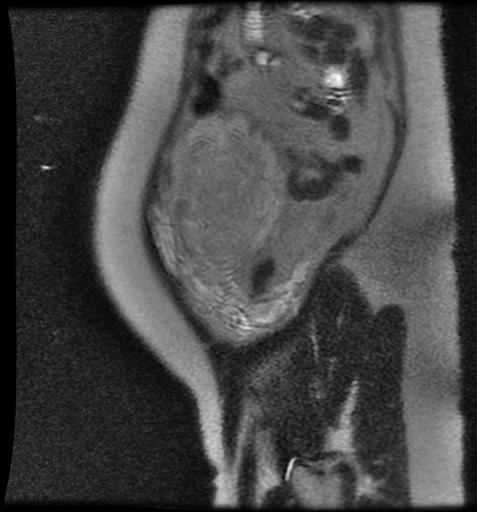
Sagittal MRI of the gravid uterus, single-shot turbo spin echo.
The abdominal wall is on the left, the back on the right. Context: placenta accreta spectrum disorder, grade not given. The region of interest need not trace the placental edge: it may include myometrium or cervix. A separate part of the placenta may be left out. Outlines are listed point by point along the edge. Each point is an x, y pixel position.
Region of interest for placenta accreta: outline (209, 119) (245, 120) (278, 158) (280, 188) (236, 266) (224, 276) (193, 282) (161, 254) (160, 189) (174, 153).
From top to bottom the region covers roughly 30% of the picture.